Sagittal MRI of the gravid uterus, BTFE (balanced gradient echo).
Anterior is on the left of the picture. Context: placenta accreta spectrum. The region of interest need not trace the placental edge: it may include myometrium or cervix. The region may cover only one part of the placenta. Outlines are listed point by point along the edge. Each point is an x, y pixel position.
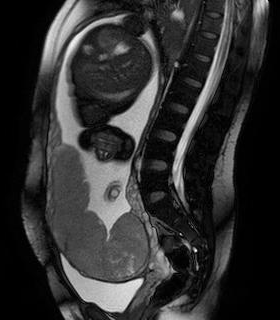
Measurements: The region of interest for placenta accreta takes up about 10% of the picture's area. It spans about 40% of the picture's height.
Position of the region of interest for placenta accreta: outline (59, 144) (68, 145) (79, 155) (87, 178) (87, 202) (80, 209) (95, 215) (104, 228) (105, 240) (110, 239) (117, 220) (133, 209) (127, 186) (130, 179) (136, 179) (156, 233) (158, 255) (153, 265) (127, 279) (110, 280) (86, 275) (67, 260) (46, 216) (45, 162).